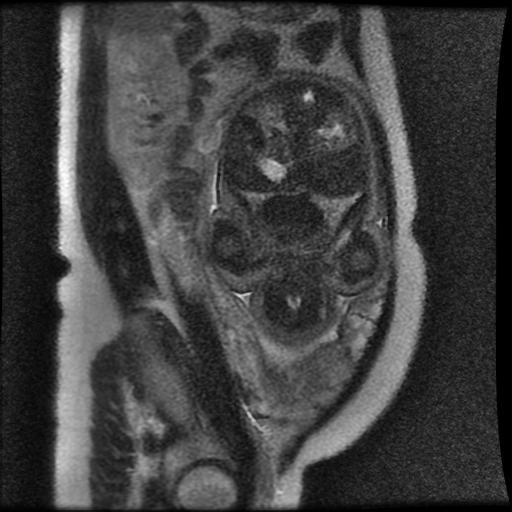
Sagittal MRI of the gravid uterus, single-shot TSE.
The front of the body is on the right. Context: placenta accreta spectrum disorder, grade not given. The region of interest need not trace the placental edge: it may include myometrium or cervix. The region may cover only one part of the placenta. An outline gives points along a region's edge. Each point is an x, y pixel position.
{"placenta accreta region of interest": "outline (386, 274) (359, 292) (331, 343) (289, 364) (262, 356) (241, 317) (220, 298) (220, 337) (245, 405) (255, 414) (295, 414) (337, 388) (376, 315)"}
From top to bottom the region covers roughly 25% of the picture.